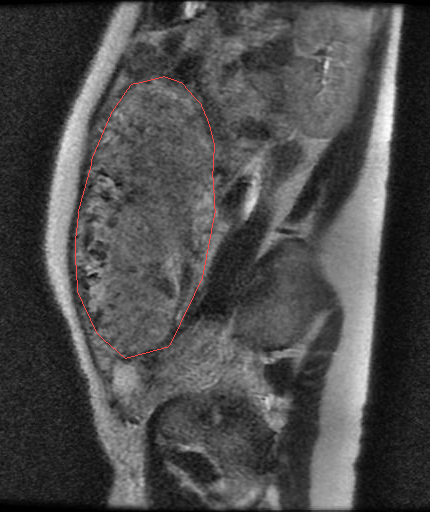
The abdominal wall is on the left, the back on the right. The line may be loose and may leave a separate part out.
Sagittal MRI of the gravid uterus, single-shot turbo spin echo, with an outline drawn in.
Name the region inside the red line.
The region of interest for placenta accreta. It takes up about 13% of the picture's area. From top to bottom the region covers roughly 55% of the picture.